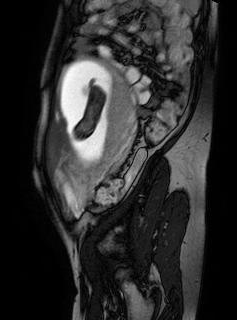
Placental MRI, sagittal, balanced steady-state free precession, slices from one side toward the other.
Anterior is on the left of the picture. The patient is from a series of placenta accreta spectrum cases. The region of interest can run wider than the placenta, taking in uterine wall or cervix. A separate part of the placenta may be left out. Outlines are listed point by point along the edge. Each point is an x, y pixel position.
Image 1: region of interest for placenta accreta, outline (101, 58) (111, 64) (129, 85) (137, 105) (135, 136) (126, 159) (115, 174) (100, 185) (79, 217) (69, 217) (52, 183) (66, 151) (67, 141) (82, 168) (89, 169) (103, 157) (113, 79).
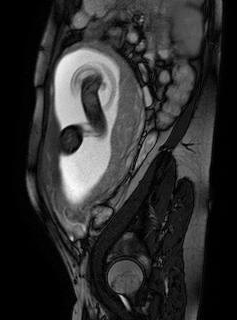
Image 2: region of interest, outline (84, 40) (99, 40) (117, 50) (132, 70) (142, 93) (144, 108) (144, 121) (127, 173) (114, 193) (99, 204) (89, 207) (86, 203) (104, 178) (113, 152) (111, 137) (119, 111) (121, 76) (120, 64) (113, 55) (102, 50) (80, 47) (65, 53) (70, 46).
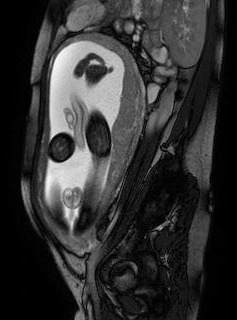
Image 3: region of interest, outline (86, 32) (107, 35) (125, 47) (136, 64) (144, 85) (145, 97) (145, 111) (138, 138) (121, 185) (104, 217) (91, 226) (111, 172) (112, 132) (119, 116) (125, 62) (113, 49) (89, 39) (73, 41) (59, 49) (66, 38).
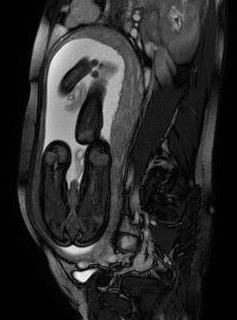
Image 4: region of interest, outline (87, 25) (117, 30) (127, 40) (132, 47) (144, 85) (138, 122) (126, 161) (122, 207) (110, 241) (104, 244) (111, 208) (111, 129) (113, 118) (120, 106) (125, 76) (124, 58) (107, 44) (85, 37) (70, 39) (52, 51) (66, 32).
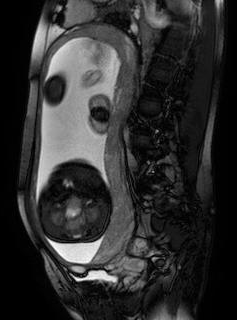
Image 5: region of interest, outline (85, 23) (109, 25) (128, 34) (138, 50) (140, 68) (136, 92) (122, 130) (126, 150) (125, 171) (137, 222) (123, 256) (118, 260) (94, 265) (92, 261) (107, 236) (115, 209) (106, 167) (106, 149) (121, 69) (120, 52) (104, 40) (92, 36) (76, 36) (50, 54) (46, 70) (48, 49) (56, 38) (64, 30).
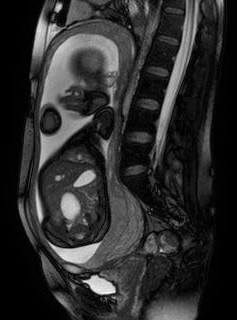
Image 6: region of interest, outline (87, 19) (108, 19) (118, 24) (132, 33) (137, 45) (134, 64) (124, 88) (116, 148) (117, 175) (140, 204) (145, 230) (132, 253) (142, 254) (142, 265) (128, 286) (90, 269) (88, 271) (82, 266) (91, 262) (107, 239) (113, 224) (107, 157) (116, 125) (120, 63) (117, 44) (105, 34) (74, 32) (58, 45) (48, 61) (44, 75) (43, 62) (51, 41) (75, 22).
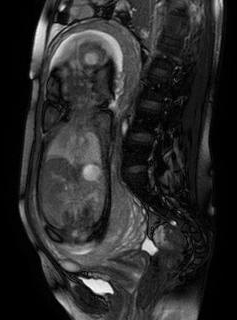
Image 7: region of interest, outline (86, 18) (117, 21) (135, 36) (142, 55) (140, 80) (122, 119) (117, 165) (126, 188) (147, 211) (144, 237) (139, 250) (126, 251) (117, 258) (132, 253) (147, 255) (148, 261) (135, 286) (102, 272) (67, 271) (56, 261) (58, 249) (73, 255) (95, 253) (105, 242) (112, 219) (112, 149) (116, 136) (116, 118) (125, 91) (122, 47) (113, 34) (91, 29) (70, 33) (53, 46) (55, 38) (63, 31).
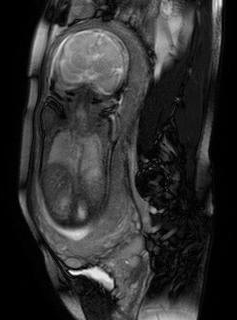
Image 8: region of interest, outline (94, 18) (101, 22) (118, 20) (132, 27) (150, 57) (150, 86) (143, 105) (131, 124) (125, 151) (130, 188) (140, 220) (140, 231) (137, 236) (116, 247) (100, 262) (85, 267) (69, 268) (59, 259) (69, 249) (93, 232) (104, 220) (112, 190) (116, 145) (121, 132) (121, 110) (133, 74) (133, 54) (125, 39) (117, 32) (108, 29) (67, 31) (74, 21).
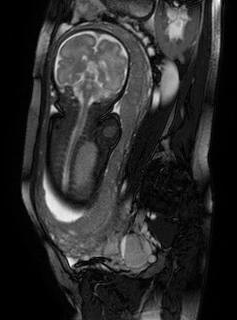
Image 9: region of interest, outline (95, 20) (119, 24) (133, 34) (148, 57) (151, 93) (127, 153) (122, 182) (117, 187) (120, 206) (129, 216) (122, 237) (109, 256) (84, 258) (70, 254) (58, 245) (47, 230) (44, 216) (47, 214) (60, 223) (71, 223) (92, 209) (108, 177) (112, 156) (123, 133) (121, 111) (134, 70) (131, 51) (123, 37) (95, 26).
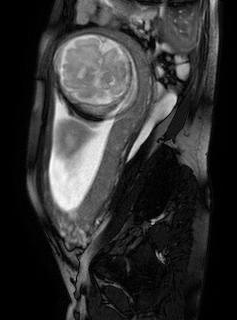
Image 10: region of interest, outline (90, 28) (110, 28) (130, 35) (146, 51) (153, 79) (149, 111) (130, 143) (105, 213) (85, 247) (80, 248) (67, 242) (52, 222) (76, 212) (85, 199) (96, 176) (112, 127) (137, 103) (140, 87) (136, 60) (129, 49) (114, 38) (92, 32).
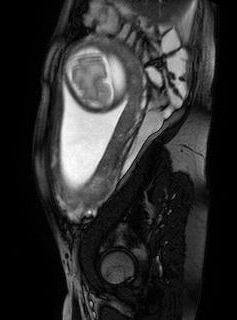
Image 11: region of interest, outline (110, 38) (133, 50) (143, 67) (147, 93) (139, 124) (129, 146) (120, 178) (101, 204) (97, 214) (83, 217) (80, 221) (65, 213) (59, 202) (61, 199) (78, 197) (94, 178) (113, 138) (131, 92) (132, 68) (123, 55) (111, 45).